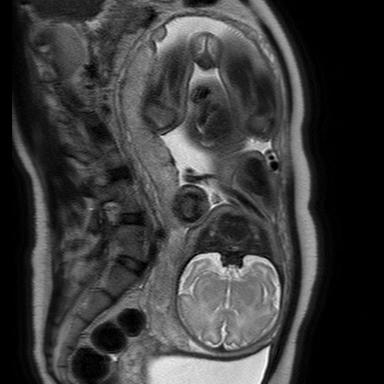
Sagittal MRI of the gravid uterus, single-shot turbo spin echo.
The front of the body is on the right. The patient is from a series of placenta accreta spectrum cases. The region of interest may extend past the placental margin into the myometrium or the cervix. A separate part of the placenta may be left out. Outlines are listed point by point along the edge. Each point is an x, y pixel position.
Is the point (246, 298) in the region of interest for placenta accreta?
No, it lies outside the region.
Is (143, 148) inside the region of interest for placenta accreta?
Yes, it lies within the region.
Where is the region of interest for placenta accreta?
Region of interest for placenta accreta: outline (146, 35) (137, 38) (126, 59) (116, 89) (118, 115) (135, 170) (158, 220) (167, 230) (164, 246) (142, 289) (140, 300) (153, 337) (182, 351) (187, 344) (171, 313) (171, 281) (179, 259) (183, 231) (168, 210) (178, 183) (177, 172) (167, 150) (143, 127) (138, 113) (143, 71) (152, 54).